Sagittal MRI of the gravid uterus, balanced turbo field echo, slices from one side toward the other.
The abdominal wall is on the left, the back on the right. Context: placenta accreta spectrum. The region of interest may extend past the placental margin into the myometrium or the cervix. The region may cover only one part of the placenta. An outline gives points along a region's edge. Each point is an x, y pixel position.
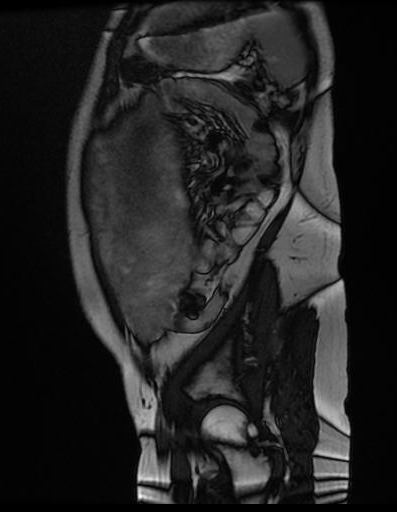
Image 1: region of interest for placenta accreta, outline 166,114 176,150 190,256 172,288 167,329 147,343 131,327 111,284 93,224 93,169 103,139 116,131 121,218 132,233 157,235 160,137.
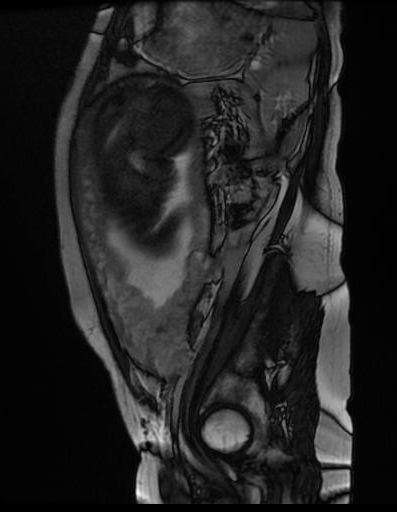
Image 2: region of interest, outline 199,154 207,197 210,265 190,313 191,349 186,366 166,378 151,373 131,357 117,336 92,254 100,231 102,241 120,258 128,259 124,279 154,306 164,304 187,274 198,235 191,173.
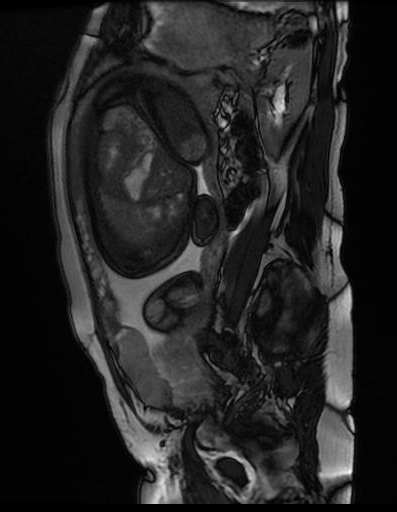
Image 3: region of interest, outline 229,230 216,277 214,309 197,338 200,353 216,381 214,397 191,414 175,415 147,406 106,338 100,315 101,302 107,292 115,304 119,324 135,328 145,338 149,357 158,374 180,388 176,370 158,346 183,332 200,311 207,295 203,251.
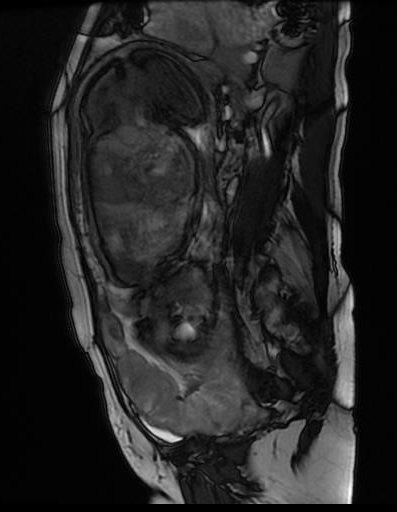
Image 4: region of interest, outline 103,287 120,322 126,349 139,354 146,364 168,372 181,395 200,385 199,365 218,327 229,320 247,389 265,412 256,430 240,436 203,432 176,435 147,423 129,403 106,350 97,304.
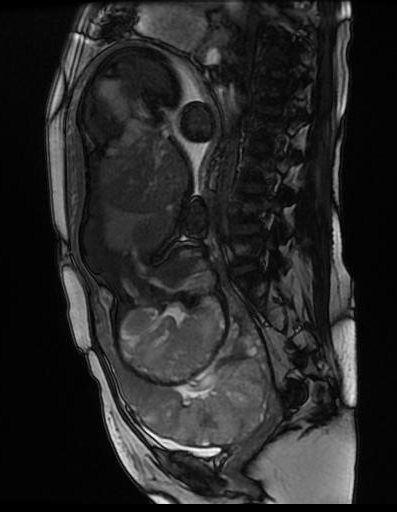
Image 5: region of interest, outline 231,290 261,334 281,415 265,440 253,447 239,443 183,445 162,438 148,429 123,399 97,332 96,307 99,303 106,312 110,341 126,370 146,383 176,392 186,405 210,395 218,363 234,343 238,325 229,299.
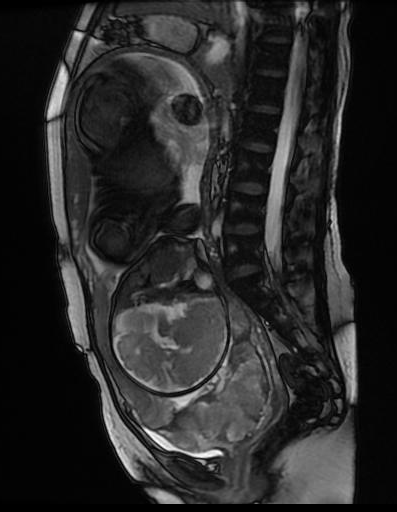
Image 6: region of interest, outline 100,275 106,288 105,342 117,368 141,390 178,406 216,388 232,342 228,329 232,293 243,302 261,322 283,386 285,404 274,424 246,450 237,452 222,448 181,450 150,431 122,396 101,356 92,312.
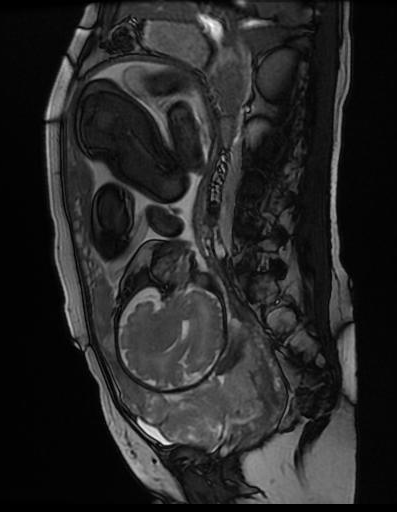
Image 7: region of interest, outline 94,266 109,283 109,324 120,369 134,387 165,401 183,399 214,377 233,325 232,287 252,310 289,387 274,430 243,448 207,449 206,443 167,440 125,405 96,334.
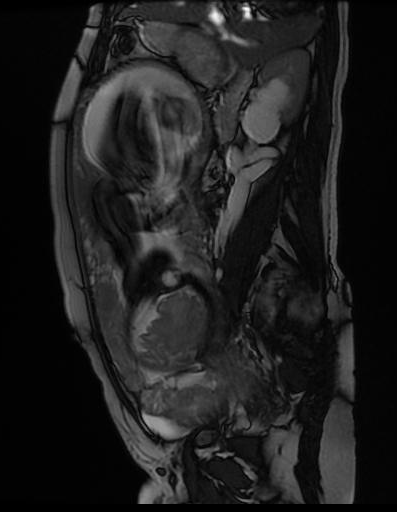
Image 8: region of interest, outline 191,211 204,236 212,273 225,300 231,335 259,369 258,381 252,391 242,401 233,403 228,415 200,427 181,425 174,417 150,415 140,409 136,398 116,373 96,321 94,296 89,285 93,272 102,264 113,280 134,360 146,370 173,383 181,374 201,372 206,367 205,359 213,337 215,310 203,276 186,254 186,226.
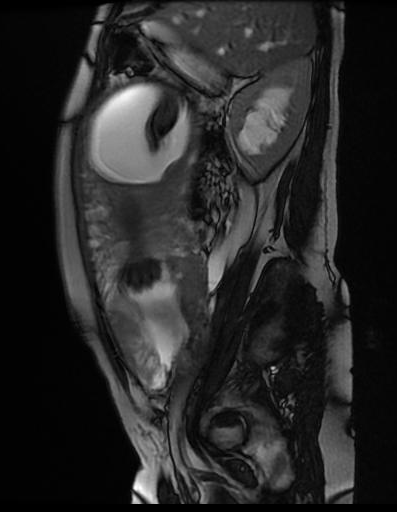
Image 9: region of interest, outline 171,254 187,256 203,263 209,317 201,336 180,354 167,371 162,384 156,386 146,383 134,369 108,310 114,292 125,293 136,303 155,336 157,354 167,368 182,348 188,330 166,263.
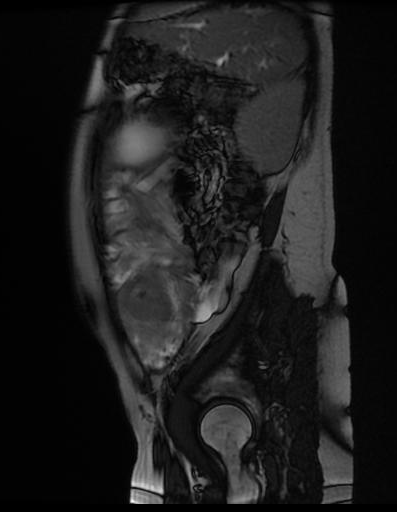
Image 10: region of interest, outline 149,265 178,267 196,284 182,343 167,364 157,366 144,364 129,342 115,296 140,266.